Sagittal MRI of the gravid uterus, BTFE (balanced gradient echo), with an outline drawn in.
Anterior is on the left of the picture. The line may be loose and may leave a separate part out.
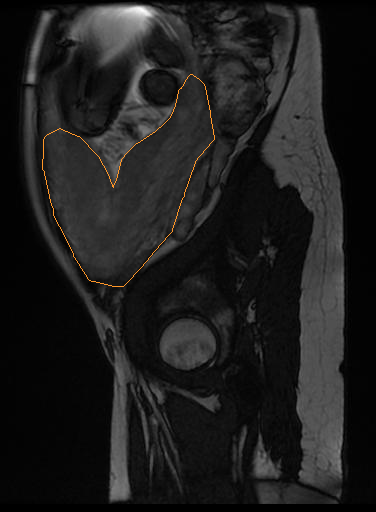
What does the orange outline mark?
The placental region of interest. It takes up about 9% of the picture's area. From top to bottom the region covers roughly 40% of the picture.